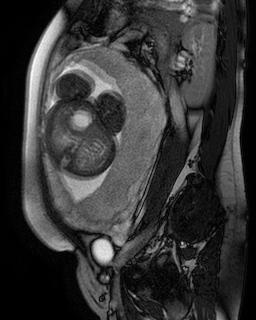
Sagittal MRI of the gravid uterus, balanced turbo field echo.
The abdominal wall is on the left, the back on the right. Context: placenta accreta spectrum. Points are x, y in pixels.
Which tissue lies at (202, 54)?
Maternal kidney.
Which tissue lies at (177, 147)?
Iliopsoas muscle.
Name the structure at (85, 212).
Placenta.
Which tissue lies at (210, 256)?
Gluteal muscle.
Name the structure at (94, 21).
Maternal bowel.